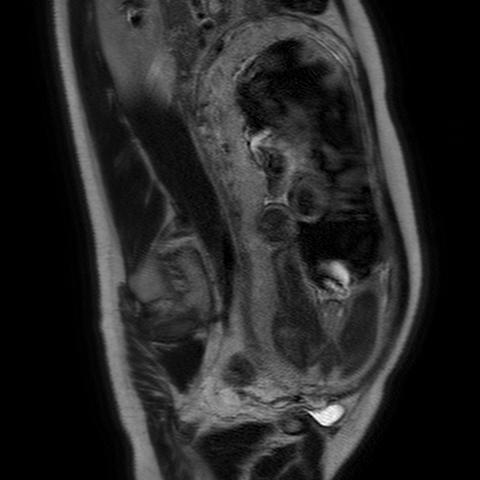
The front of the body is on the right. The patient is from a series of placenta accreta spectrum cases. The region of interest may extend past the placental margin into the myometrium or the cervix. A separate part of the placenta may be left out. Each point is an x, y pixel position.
Placental MRI, sagittal.
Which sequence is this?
Single-shot turbo spin echo (ssh-TSE).
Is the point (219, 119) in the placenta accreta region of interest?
Yes.
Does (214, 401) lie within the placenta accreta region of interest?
No.